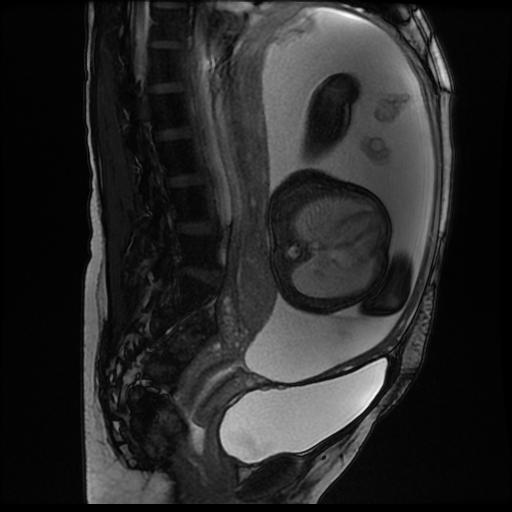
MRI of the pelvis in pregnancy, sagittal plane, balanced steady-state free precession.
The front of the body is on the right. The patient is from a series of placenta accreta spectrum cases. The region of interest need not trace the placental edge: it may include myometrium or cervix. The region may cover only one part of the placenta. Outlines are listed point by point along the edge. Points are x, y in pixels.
Placental region of interest: outline (307, 2) (268, 5) (253, 14) (234, 46) (212, 103) (218, 156) (234, 210) (215, 311) (218, 329) (189, 364) (175, 390) (175, 405) (198, 425) (239, 391) (265, 382) (240, 358) (274, 299) (263, 228) (267, 148) (261, 57) (270, 37).
- From top to bottom the region covers roughly 85% of the picture.
- It takes up about 7% of the picture's area.